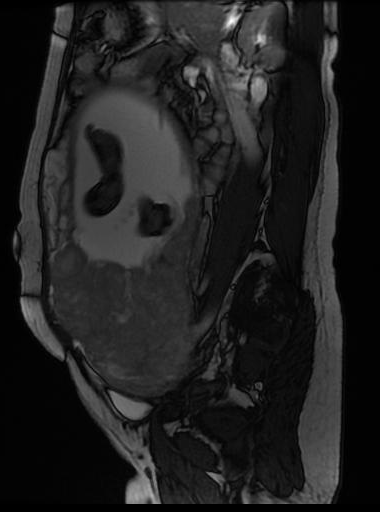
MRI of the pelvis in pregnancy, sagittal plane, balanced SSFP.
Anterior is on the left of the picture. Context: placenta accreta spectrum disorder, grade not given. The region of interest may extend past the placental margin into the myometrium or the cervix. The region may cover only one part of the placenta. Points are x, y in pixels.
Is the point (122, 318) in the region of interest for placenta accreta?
Yes, it lies within the region.
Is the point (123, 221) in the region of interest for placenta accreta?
No.
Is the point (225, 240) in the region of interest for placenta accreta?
No, it is outside.